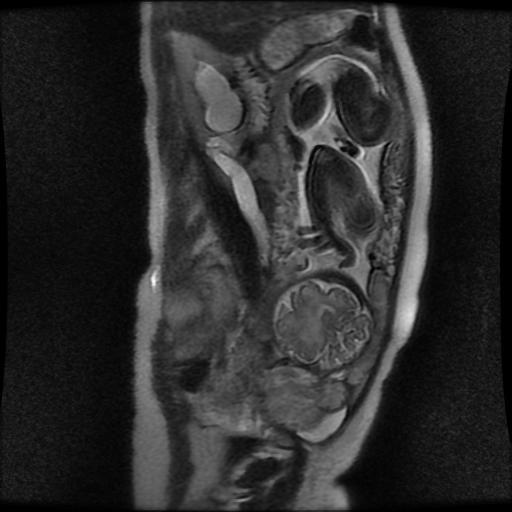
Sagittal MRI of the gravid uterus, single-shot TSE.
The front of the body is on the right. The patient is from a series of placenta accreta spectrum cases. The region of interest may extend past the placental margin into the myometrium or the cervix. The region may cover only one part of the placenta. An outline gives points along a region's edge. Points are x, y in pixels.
From top to bottom the region of interest for placenta accreta covers roughly 35% of the picture.
Region of interest for placenta accreta: outline 385,244 376,248 369,282 375,329 365,352 342,380 301,372 273,360 271,328 276,299 293,275 288,256 239,328 228,373 228,398 234,408 250,409 280,430 310,431 326,411 338,410 351,398 378,349 389,308 393,259.